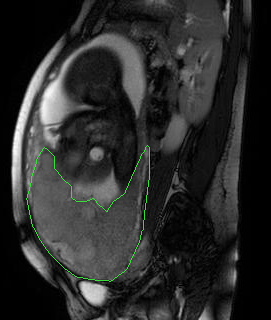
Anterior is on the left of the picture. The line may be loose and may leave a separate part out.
Sagittal MRI of a pregnant patient, balanced steady-state free precession, with an outline drawn in.
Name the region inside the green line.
The region of interest for placenta accreta. It spans about 40% of the picture's height. It fills about 10% of the picture.